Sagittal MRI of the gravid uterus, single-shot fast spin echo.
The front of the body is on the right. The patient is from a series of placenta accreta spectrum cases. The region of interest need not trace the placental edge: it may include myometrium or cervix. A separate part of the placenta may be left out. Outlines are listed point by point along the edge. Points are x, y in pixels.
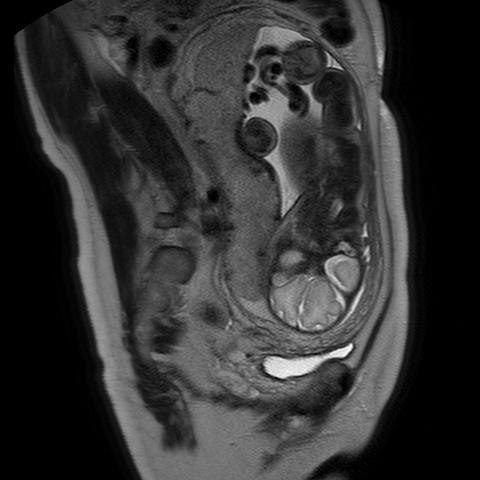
Position of the region of interest for placenta accreta: outline (248, 8) (192, 30) (173, 61) (169, 97) (219, 193) (225, 236) (215, 287) (252, 328) (263, 320) (261, 270) (277, 198) (268, 169) (237, 142) (239, 80) (264, 18) (263, 10).
The region is at most about 20% as thick as it is long.